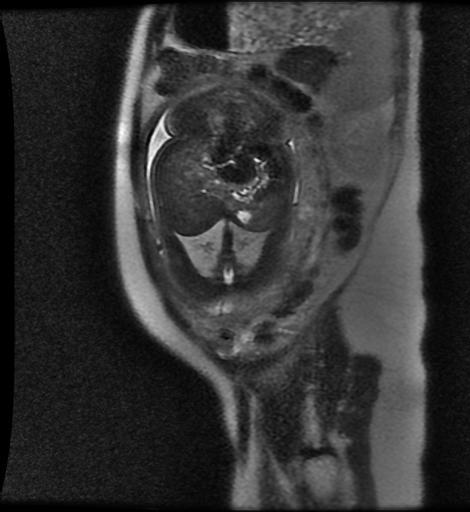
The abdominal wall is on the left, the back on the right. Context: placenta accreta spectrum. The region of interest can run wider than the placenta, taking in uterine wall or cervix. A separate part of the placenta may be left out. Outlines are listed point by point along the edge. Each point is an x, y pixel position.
Sagittal MRI of the gravid uterus, single-shot TSE.
Placental region of interest: outline (292, 114) (312, 127) (321, 158) (327, 193) (321, 254) (300, 284) (257, 326) (242, 349) (228, 354) (184, 322) (175, 300) (205, 315) (221, 315) (265, 296) (282, 278) (291, 252) (301, 196).
Measurements: The region spans about 45% of the picture's height. It fills about 3% of the picture.